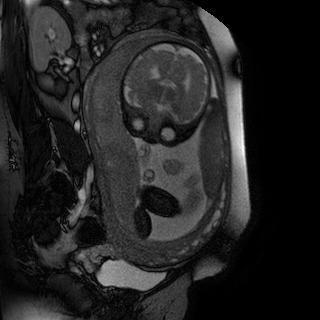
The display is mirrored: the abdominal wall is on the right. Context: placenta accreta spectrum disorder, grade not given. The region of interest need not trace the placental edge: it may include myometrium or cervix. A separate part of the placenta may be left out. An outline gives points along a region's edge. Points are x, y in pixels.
Placental MRI, sagittal, balanced SSFP.
Position of the placental region of interest: outline (168, 31) (139, 31) (117, 41) (94, 68) (83, 93) (82, 112) (97, 172) (100, 219) (107, 240) (119, 255) (144, 265) (163, 266) (193, 256) (220, 227) (228, 207) (230, 152) (219, 104) (204, 124) (201, 145) (211, 209) (189, 234) (179, 238) (154, 243) (136, 234) (133, 207) (137, 155) (133, 140) (119, 120) (117, 97) (127, 61) (147, 44) (173, 37).
- The region spans about 75% of the picture's height.